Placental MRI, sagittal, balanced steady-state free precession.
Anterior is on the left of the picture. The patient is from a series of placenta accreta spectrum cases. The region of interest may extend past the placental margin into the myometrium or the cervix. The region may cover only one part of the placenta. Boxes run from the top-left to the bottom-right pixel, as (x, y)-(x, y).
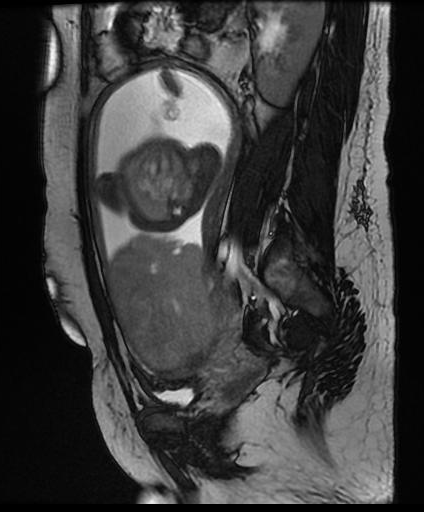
- The region of interest for placenta accreta takes up about 6% of the picture's area.
- It spans about 30% of the picture's height.
Region of interest for placenta accreta: box (102, 237)-(223, 379).